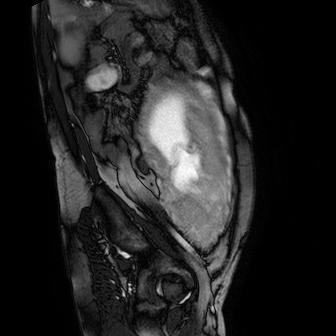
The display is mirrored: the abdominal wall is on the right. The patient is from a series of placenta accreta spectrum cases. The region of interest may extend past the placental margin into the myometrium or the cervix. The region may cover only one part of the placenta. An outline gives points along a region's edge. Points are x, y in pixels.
Placental MRI, sagittal, balanced turbo field echo.
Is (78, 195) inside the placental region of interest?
No, it is outside.
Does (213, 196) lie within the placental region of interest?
Yes, it is inside.
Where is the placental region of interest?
Placental region of interest: outline (191, 103) (187, 103) (190, 126) (200, 151) (199, 177) (195, 187) (179, 196) (169, 179) (166, 156) (155, 146) (146, 145) (158, 174) (159, 191) (165, 210) (190, 241) (207, 252) (215, 246) (228, 221) (233, 197) (233, 164) (224, 118) (215, 109).